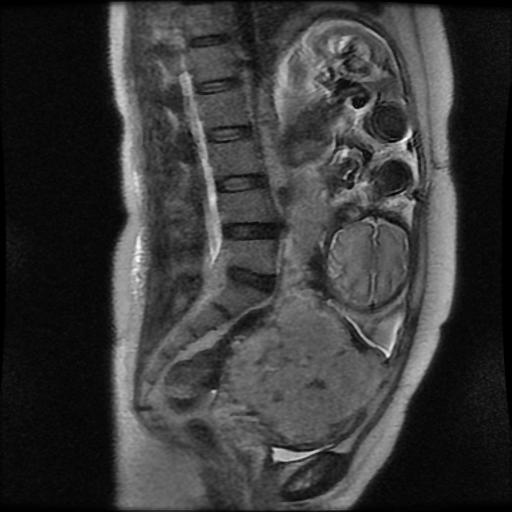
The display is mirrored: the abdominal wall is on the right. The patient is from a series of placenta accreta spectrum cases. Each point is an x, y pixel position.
Sagittal MRI of a pregnant patient, single-shot fast spin echo.
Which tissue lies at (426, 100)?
Subcutaneous fat.
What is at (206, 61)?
Maternal vertebral body.
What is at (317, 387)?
Placenta.
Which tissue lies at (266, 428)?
Cervix.